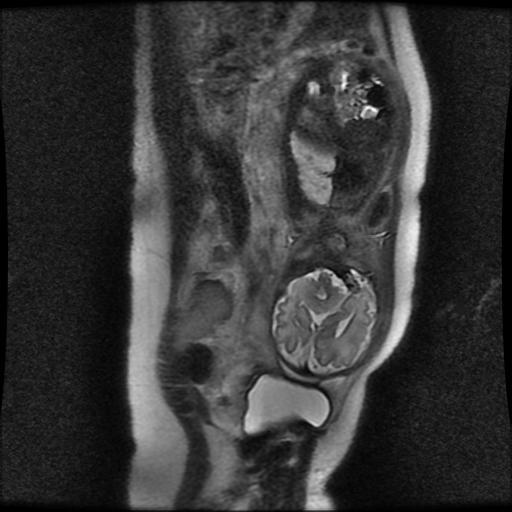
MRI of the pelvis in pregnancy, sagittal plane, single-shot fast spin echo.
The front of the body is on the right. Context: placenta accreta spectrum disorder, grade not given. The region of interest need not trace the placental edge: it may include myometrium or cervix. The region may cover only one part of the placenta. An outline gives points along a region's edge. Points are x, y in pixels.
Placental region of interest: outline (298, 65) (280, 67) (259, 98) (253, 144) (258, 191) (268, 231) (265, 256) (247, 315) (247, 343) (261, 369) (275, 371) (278, 368) (268, 318) (289, 248) (277, 166) (279, 131).
- The region takes up about 3% of the picture's area.
- It spans about 60% of the picture's height.